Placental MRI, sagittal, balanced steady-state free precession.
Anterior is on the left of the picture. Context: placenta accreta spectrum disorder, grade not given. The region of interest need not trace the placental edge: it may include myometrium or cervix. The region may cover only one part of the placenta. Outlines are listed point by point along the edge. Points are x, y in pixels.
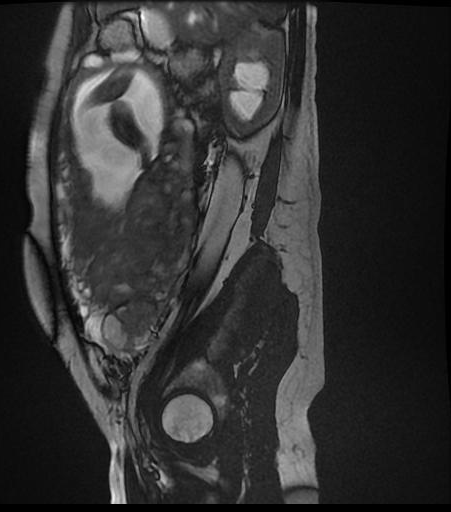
The placental region of interest fills about 9% of the picture. From top to bottom the region covers roughly 50% of the picture.
Placental region of interest: outline 177,107 193,126 187,259 151,337 135,352 114,352 84,334 69,306 59,220 63,156 70,141 85,197 126,209 161,151.